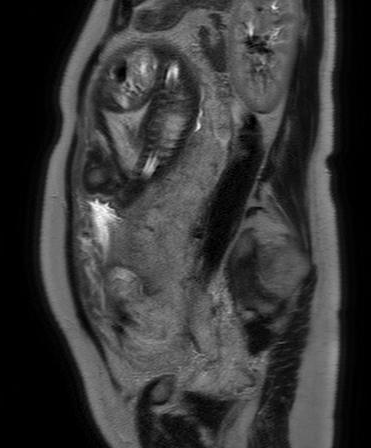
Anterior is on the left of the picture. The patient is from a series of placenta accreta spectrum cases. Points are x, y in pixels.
Sagittal MRI of the gravid uterus, single-shot fast spin echo.
Position of the paraspinal muscle: (303, 88).
Position of the iliopsoas muscle: (244, 170) and (228, 209).
Position of the placenta: (153, 275).
Position of the gluteal muscle: (282, 372).
Position of the subcutaneous fat: (307, 416).